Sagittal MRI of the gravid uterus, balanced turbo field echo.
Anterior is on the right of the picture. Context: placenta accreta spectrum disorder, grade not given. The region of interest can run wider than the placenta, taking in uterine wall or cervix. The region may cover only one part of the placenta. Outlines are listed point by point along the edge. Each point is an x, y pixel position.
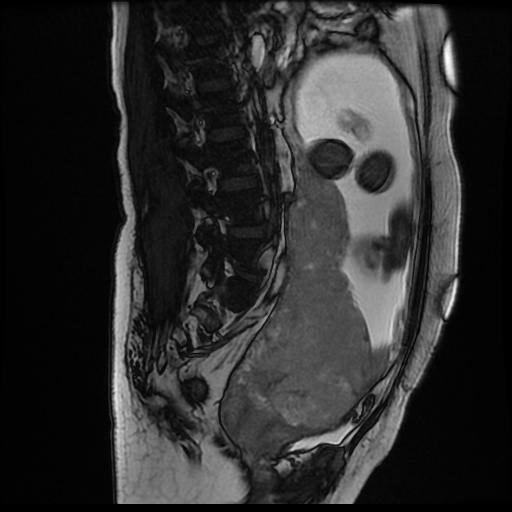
The placental region of interest spans about 55% of the picture's height. At its thickest the region measures about 40% of its long extent.
{"placental region of interest": "outline 300,168 283,285 227,382 221,408 230,440 271,459 303,436 336,428 386,367 386,347 375,357 369,352 363,322 337,270 347,222 338,188"}